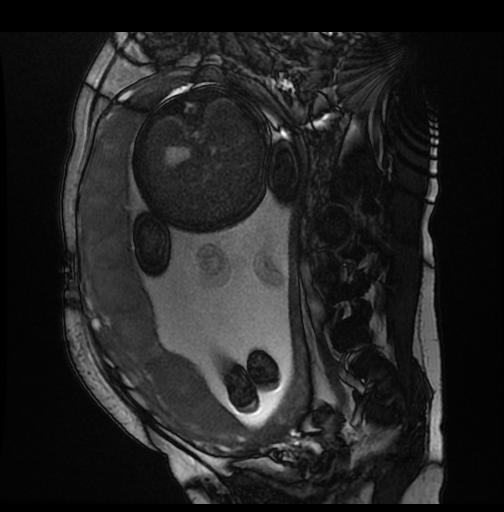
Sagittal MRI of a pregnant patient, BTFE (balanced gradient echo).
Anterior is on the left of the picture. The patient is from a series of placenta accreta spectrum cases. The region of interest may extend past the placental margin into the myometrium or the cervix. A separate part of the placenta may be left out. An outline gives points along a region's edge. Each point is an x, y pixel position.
The placental region of interest fills about 8% of the picture.
Position of the placental region of interest: outline (117, 112) (136, 113) (126, 166) (127, 226) (158, 341) (199, 372) (227, 414) (280, 437) (275, 444) (213, 455) (173, 435) (111, 370) (86, 321) (75, 212) (94, 127).